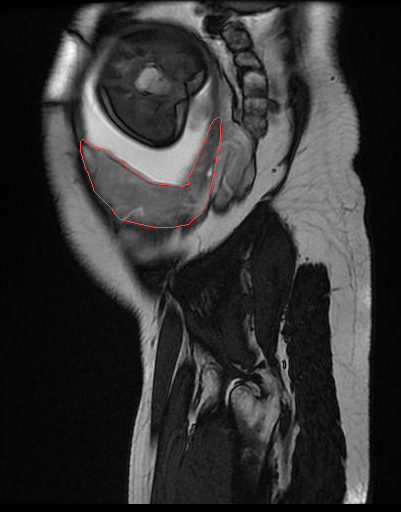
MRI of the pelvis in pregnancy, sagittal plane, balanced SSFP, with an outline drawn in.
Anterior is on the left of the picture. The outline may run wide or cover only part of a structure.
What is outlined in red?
The placental region of interest. From top to bottom the region covers roughly 20% of the picture.